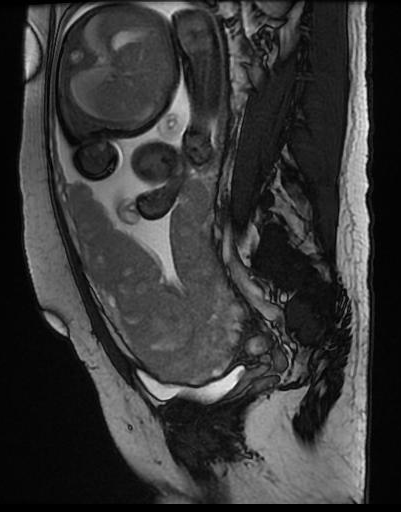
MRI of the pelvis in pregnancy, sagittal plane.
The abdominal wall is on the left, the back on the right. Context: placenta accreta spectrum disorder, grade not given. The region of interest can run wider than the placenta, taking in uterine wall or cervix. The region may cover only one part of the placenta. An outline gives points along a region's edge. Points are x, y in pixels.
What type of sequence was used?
Balanced SSFP.
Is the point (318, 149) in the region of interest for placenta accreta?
No.
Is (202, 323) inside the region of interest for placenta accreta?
Yes, it is inside.
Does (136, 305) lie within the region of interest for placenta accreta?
Yes, it lies within the region.
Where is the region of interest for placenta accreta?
Region of interest for placenta accreta: outline 210,178 216,178 212,242 244,303 244,325 231,364 217,378 201,385 163,382 132,354 92,290 71,236 67,192 74,183 86,184 108,227 151,258 166,292 185,298 187,287 171,254 170,214 181,192.